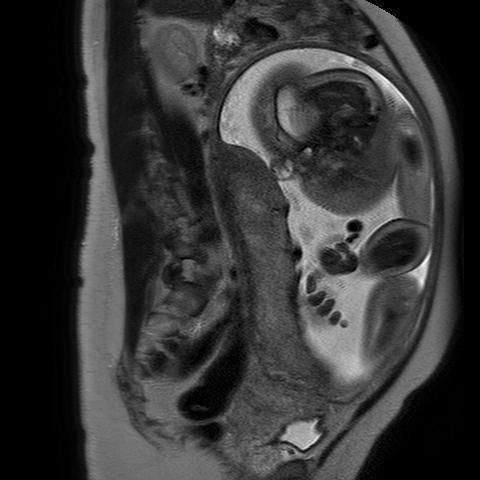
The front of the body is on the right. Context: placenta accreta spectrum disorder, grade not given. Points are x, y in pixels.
MRI of the pelvis in pregnancy, sagittal plane, single-shot TSE.
Position of the maternal kidney: (175, 51).
Position of the amniotic fluid: (236, 122).
Position of the subcutaneous fat: (107, 315) and (112, 420).
Position of the rectum or sigmoid colon: (203, 404).